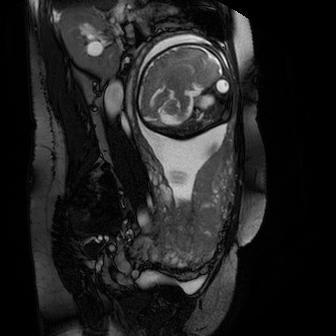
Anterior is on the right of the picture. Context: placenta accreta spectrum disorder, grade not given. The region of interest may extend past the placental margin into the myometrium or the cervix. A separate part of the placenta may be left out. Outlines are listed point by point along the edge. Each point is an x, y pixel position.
Sagittal MRI of a pregnant patient, balanced turbo field echo.
Position of the placenta accreta region of interest: outline 232,120 218,153 204,159 191,203 177,207 162,172 150,163 145,165 154,216 127,251 139,268 184,277 202,267 220,248 232,220 235,198.
The region spans about 45% of the picture's height.